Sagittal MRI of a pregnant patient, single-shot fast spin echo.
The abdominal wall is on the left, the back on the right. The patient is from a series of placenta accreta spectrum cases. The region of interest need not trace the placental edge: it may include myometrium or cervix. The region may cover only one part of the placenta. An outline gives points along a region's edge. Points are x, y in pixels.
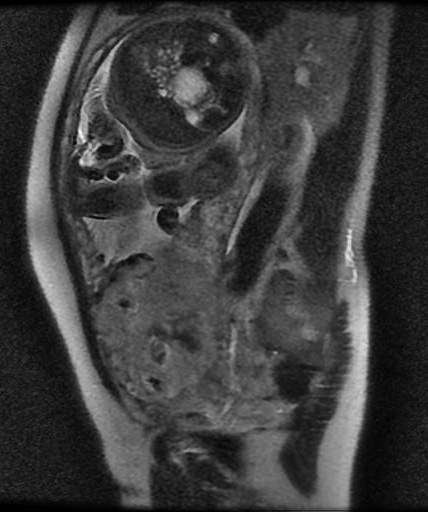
Placental region of interest: outline 175,244 200,244 221,254 231,331 214,404 162,415 146,410 99,355 93,299 112,274 154,264.
The region takes up about 8% of the picture's area. It is at most about 75% as thick as it is long.